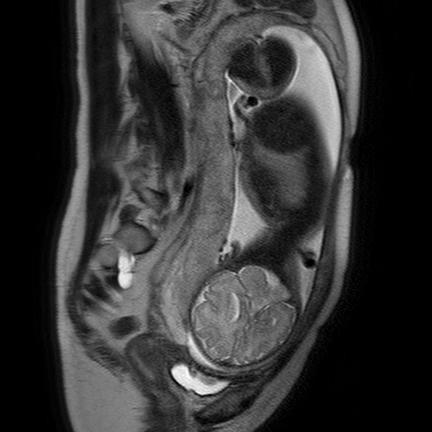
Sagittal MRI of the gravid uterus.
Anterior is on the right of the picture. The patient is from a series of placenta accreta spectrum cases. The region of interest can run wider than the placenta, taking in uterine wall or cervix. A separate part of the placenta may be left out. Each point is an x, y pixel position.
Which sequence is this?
Single-shot fast spin echo.
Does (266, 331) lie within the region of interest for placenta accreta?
No, it is outside.
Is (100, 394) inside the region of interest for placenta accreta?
No, it lies outside the region.
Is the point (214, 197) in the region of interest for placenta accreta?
Yes, it lies within the region.